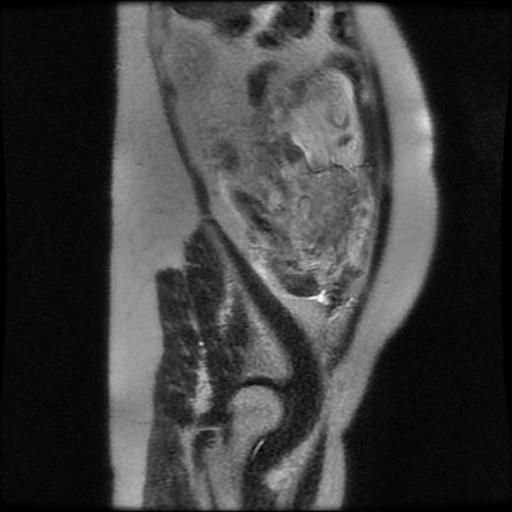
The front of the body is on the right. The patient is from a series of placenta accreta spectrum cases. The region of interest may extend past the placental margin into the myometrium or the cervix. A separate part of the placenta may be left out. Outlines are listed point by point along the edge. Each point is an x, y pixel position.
MRI of the pelvis in pregnancy, sagittal plane, single-shot TSE.
Position of the placental region of interest: outline (278, 141) (258, 150) (281, 256) (320, 290) (343, 294) (365, 245) (371, 204) (366, 169) (319, 168).
The region fills about 4% of the picture.